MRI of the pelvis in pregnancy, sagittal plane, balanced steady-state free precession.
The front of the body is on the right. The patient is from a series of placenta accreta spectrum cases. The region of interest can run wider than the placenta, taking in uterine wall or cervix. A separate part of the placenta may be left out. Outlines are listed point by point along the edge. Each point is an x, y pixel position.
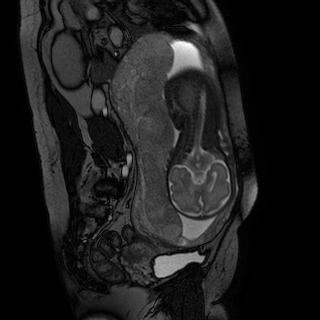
Placenta accreta region of interest: outline (149, 35) (143, 35) (118, 65) (110, 84) (110, 103) (136, 155) (137, 187) (132, 206) (136, 230) (148, 241) (186, 248) (179, 234) (177, 212) (164, 189) (172, 131) (161, 88) (171, 63) (171, 49).
- The region is at most about 25% as thick as it is long.
- From top to bottom the region covers roughly 65% of the picture.